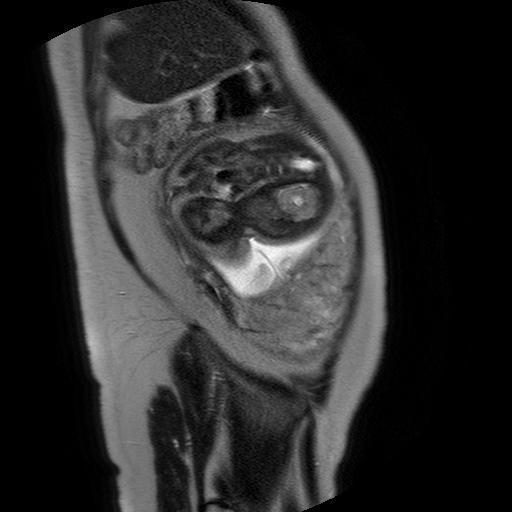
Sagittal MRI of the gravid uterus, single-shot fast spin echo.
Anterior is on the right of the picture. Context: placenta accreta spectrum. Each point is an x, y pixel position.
Maternal liver: (183, 74).
Maternal bowel: (235, 100).
Placenta: (333, 250) and (268, 302).
Amniotic fluid: (264, 262).
Hip or thigh muscle: (259, 454).